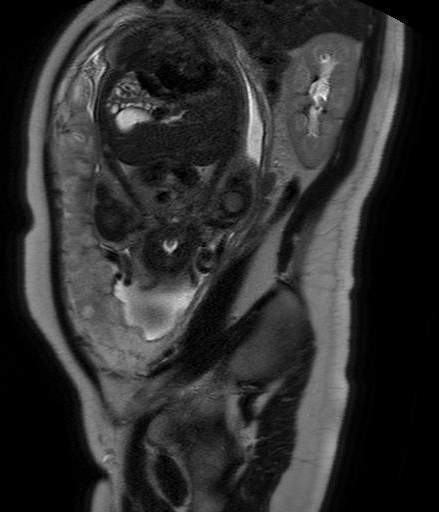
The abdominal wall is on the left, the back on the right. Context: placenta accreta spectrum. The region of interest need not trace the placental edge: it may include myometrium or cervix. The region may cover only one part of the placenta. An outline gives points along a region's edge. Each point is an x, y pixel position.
Placental MRI, sagittal, single-shot turbo spin echo.
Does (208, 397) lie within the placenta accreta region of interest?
No, it lies outside the region.
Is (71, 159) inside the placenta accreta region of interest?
Yes, it lies within the region.
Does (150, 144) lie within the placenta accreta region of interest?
No.
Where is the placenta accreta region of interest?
Placenta accreta region of interest: outline (79, 73) (84, 84) (81, 108) (91, 120) (94, 140) (88, 191) (92, 234) (100, 256) (112, 268) (111, 291) (118, 300) (121, 319) (137, 329) (146, 342) (161, 339) (159, 354) (145, 374) (126, 376) (103, 366) (81, 345) (64, 291) (58, 192) (50, 155) (51, 119).